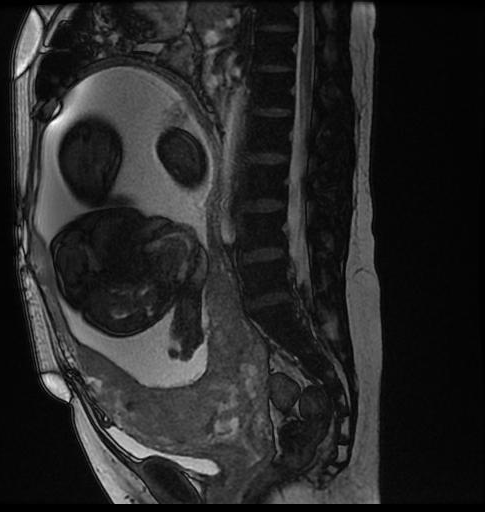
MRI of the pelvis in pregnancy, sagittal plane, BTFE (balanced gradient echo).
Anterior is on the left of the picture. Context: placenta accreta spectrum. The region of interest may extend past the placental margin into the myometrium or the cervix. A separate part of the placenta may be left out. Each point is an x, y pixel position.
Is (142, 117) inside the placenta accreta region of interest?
No, it is outside.
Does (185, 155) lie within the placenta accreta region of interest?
No, it is outside.
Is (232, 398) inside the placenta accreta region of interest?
Yes, it is inside.